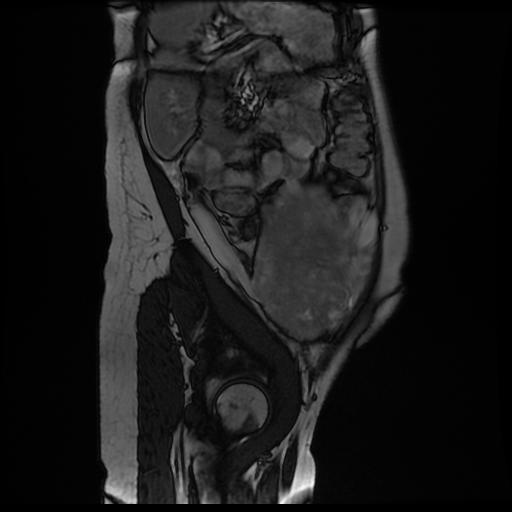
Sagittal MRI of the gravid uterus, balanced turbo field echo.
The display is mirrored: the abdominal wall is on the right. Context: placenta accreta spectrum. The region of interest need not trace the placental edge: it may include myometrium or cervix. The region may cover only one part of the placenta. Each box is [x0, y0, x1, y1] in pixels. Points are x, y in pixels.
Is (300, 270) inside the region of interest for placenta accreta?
Yes, it is inside.
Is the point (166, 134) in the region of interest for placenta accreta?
No.
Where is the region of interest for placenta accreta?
Region of interest for placenta accreta: box [256, 183, 356, 339].